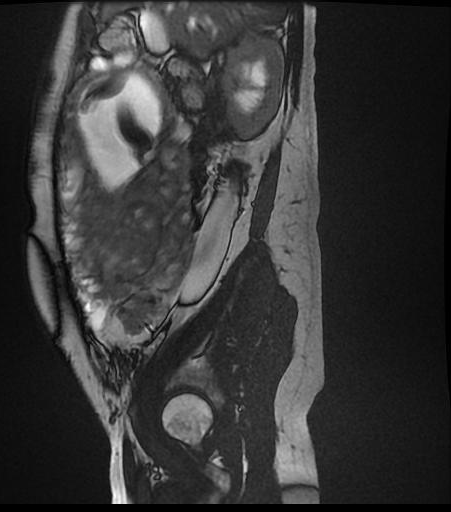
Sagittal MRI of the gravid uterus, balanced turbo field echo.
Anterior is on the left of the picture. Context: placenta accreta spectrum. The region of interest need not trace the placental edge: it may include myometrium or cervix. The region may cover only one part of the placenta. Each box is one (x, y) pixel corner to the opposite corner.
From top to bottom the placental region of interest covers roughly 45% of the picture.
Position of the placental region of interest: box (60, 108) to (193, 342).